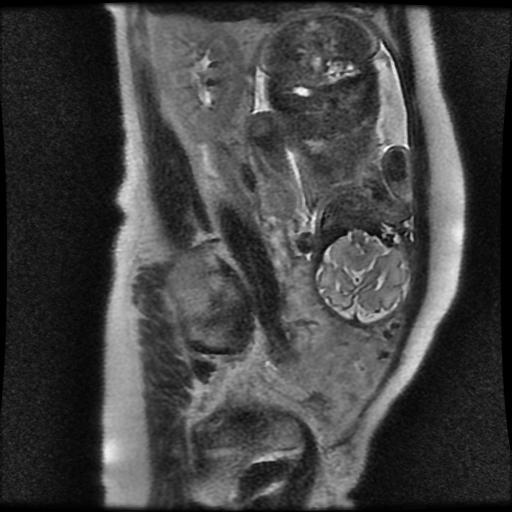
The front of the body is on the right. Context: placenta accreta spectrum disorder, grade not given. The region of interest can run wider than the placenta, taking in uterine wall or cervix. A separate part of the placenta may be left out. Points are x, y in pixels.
MRI of the pelvis in pregnancy, sagittal plane, single-shot fast spin echo.
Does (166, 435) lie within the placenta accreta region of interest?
No, it is outside.
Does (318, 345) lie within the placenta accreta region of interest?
Yes, it is inside.
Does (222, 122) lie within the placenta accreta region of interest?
No, it lies outside the region.